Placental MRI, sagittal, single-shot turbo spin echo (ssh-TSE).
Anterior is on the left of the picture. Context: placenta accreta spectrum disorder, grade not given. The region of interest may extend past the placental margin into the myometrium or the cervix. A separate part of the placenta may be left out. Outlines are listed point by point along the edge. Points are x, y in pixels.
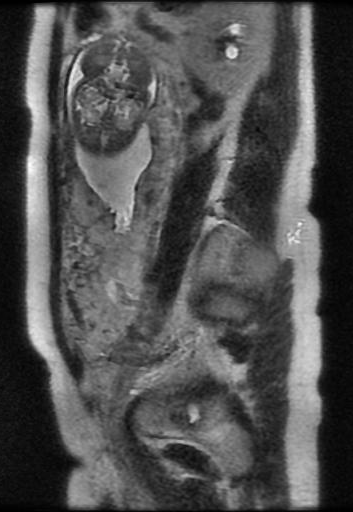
- The placental region of interest spans about 55% of the picture's height.
- At its thickest the region measures about 30% of its long extent.
Placental region of interest: outline 160,73 180,149 158,242 120,345 107,358 83,354 68,337 63,310 64,178 73,163 111,218 128,217 152,151 148,116.